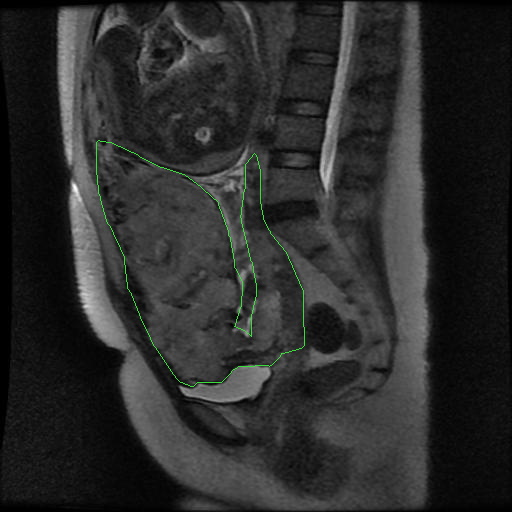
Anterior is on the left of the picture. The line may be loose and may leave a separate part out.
Sagittal MRI of the gravid uterus, single-shot fast spin echo, with an outline drawn in.
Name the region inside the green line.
The placenta accreta region of interest. It takes up about 11% of the picture's area. From top to bottom the region covers roughly 45% of the picture.